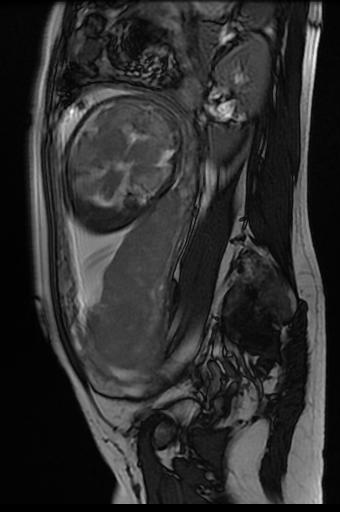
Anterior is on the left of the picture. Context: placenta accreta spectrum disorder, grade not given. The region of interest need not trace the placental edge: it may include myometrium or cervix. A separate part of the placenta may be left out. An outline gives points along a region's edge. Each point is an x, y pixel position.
Sagittal MRI of the gravid uterus, balanced turbo field echo.
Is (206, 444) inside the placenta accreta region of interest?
No, it lies outside the region.
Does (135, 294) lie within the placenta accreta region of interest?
Yes.
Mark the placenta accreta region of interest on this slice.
Placenta accreta region of interest: outline 189,185 197,189 187,237 170,278 166,340 156,385 143,398 103,394 92,387 79,361 89,314 94,304 104,300 105,271 127,234 150,217 161,198 171,189.